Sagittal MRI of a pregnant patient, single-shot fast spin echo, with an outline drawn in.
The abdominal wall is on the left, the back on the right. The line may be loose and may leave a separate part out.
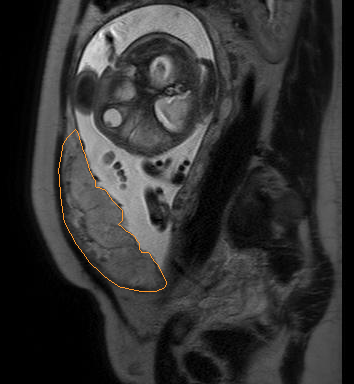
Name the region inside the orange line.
The region of interest for placenta accreta. It fills about 5% of the picture.